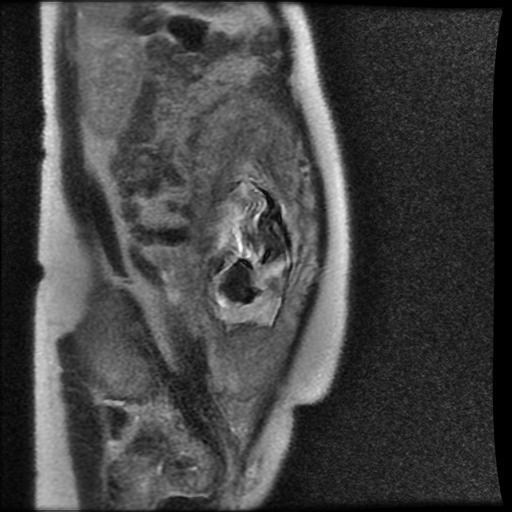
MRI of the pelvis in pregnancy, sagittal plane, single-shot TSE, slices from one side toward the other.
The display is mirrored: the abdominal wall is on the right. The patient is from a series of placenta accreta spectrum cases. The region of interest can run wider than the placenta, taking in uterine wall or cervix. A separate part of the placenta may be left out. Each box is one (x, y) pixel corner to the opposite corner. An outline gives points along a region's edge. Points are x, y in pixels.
Image 1: region of interest for placenta accreta, box (209, 322) to (293, 400).
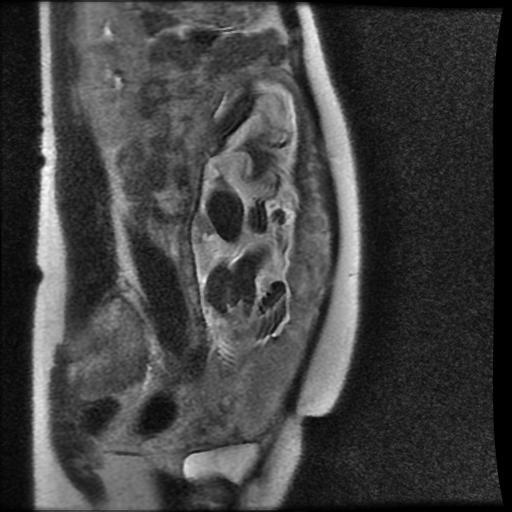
Image 2: region of interest, outline 311,244 294,249 289,316 246,367 223,379 211,346 205,375 183,396 182,420 169,431 169,452 206,451 268,430 300,374 324,297 328,257.
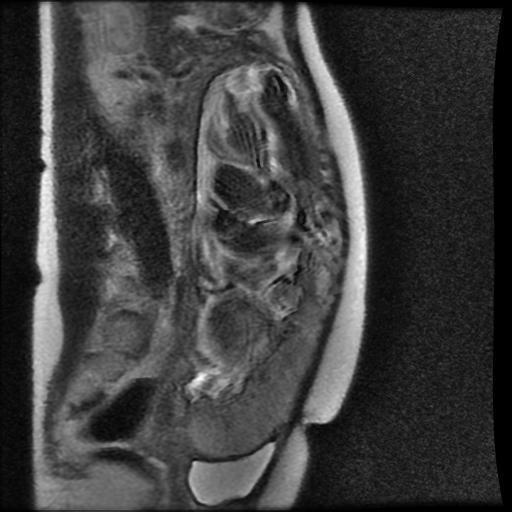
Image 3: region of interest, outline 327,241 314,243 304,253 297,270 304,291 302,301 292,308 282,337 254,367 242,391 215,403 204,397 194,404 189,402 180,391 190,374 184,356 180,352 169,356 133,446 142,457 170,463 227,460 247,454 281,426 327,331 339,293 341,254.
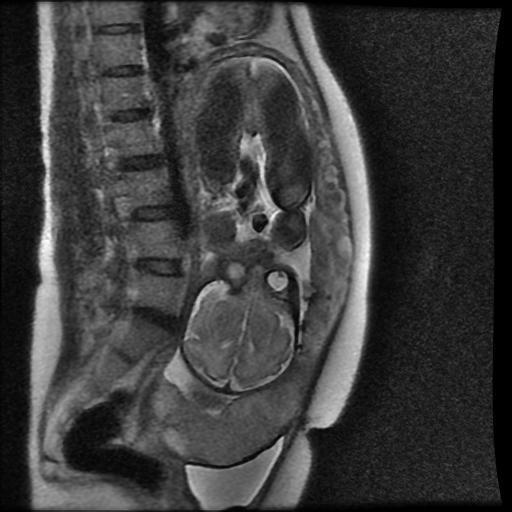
Image 4: region of interest, outline 326,203 317,205 310,223 311,305 297,360 283,379 244,396 222,416 216,416 189,404 152,366 144,372 124,433 131,447 178,464 224,465 251,455 287,429 316,373 347,295 352,252 341,218.
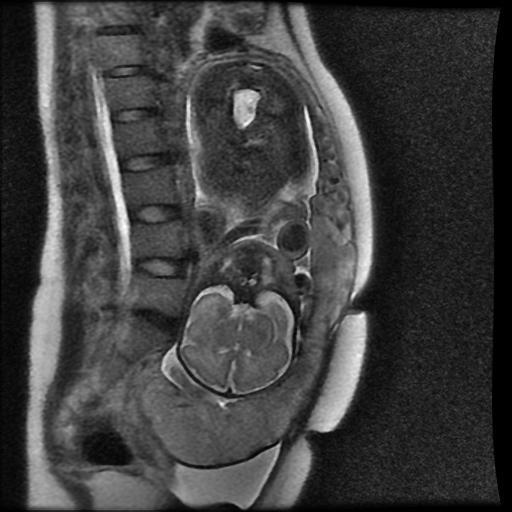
Image 5: region of interest, outline 315,197 313,315 293,374 255,400 223,407 173,391 159,356 147,357 131,384 124,430 135,454 157,469 167,469 171,458 196,466 245,459 270,446 297,416 353,287 353,245.
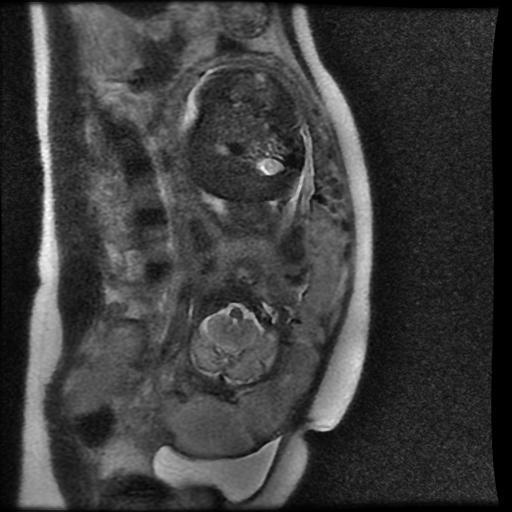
Image 6: region of interest, outline 327,195 318,195 312,204 313,281 297,322 295,350 285,374 237,402 214,403 192,392 167,369 157,372 152,387 164,437 177,452 210,459 245,455 286,425 314,382 351,273 350,227.
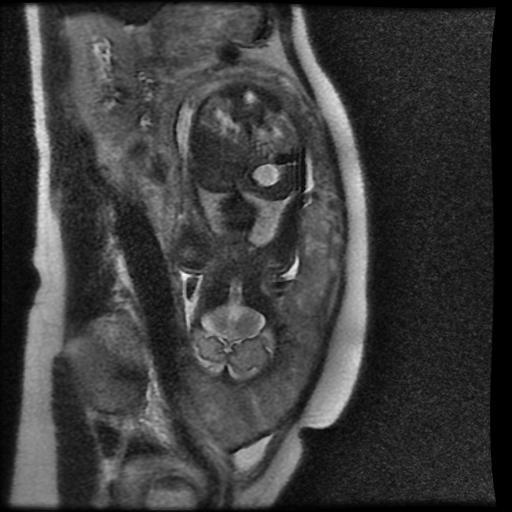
Image 7: region of interest, outline 322,194 306,208 298,278 284,298 285,342 277,368 265,380 236,387 181,365 187,400 219,447 236,447 284,417 317,358 336,271 333,209.
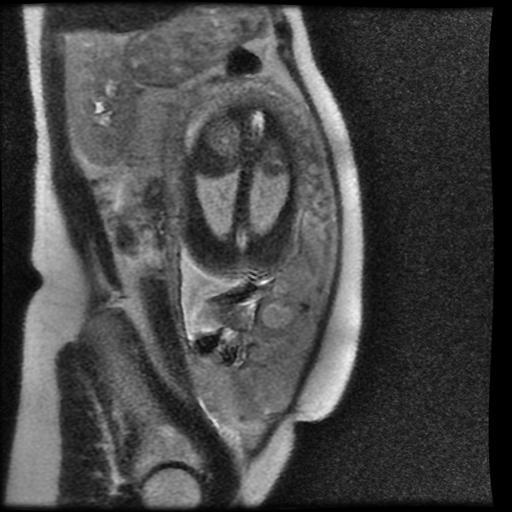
Image 8: region of interest, outline 313,247 297,250 262,298 255,343 239,365 222,366 188,344 196,387 215,418 241,436 286,402 314,340 329,275.
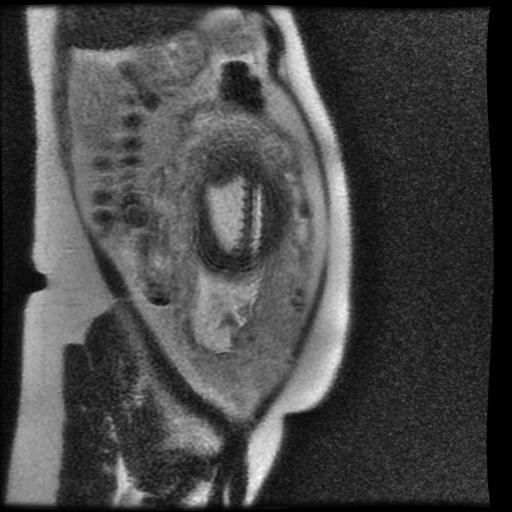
Image 9: region of interest, outline 273,255 252,327 236,333 230,354 211,355 185,326 183,358 193,384 210,405 237,419 262,397 293,350 304,304 302,268.